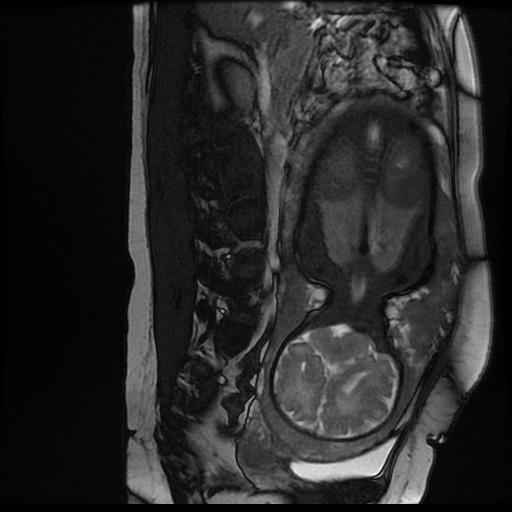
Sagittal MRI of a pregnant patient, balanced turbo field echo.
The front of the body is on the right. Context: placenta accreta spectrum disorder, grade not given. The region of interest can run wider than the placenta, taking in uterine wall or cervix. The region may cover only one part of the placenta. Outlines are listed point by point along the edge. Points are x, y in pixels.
Position of the placental region of interest: outline 444,182 438,214 435,278 418,297 392,306 392,318 404,359 404,382 395,408 372,436 353,443 325,442 285,425 271,400 267,380 264,398 243,426 241,442 245,462 278,464 297,458 324,462 355,456 393,430 447,329 457,296 461,232 453,185.
The region spans about 55% of the picture's height. It takes up about 4% of the picture's area.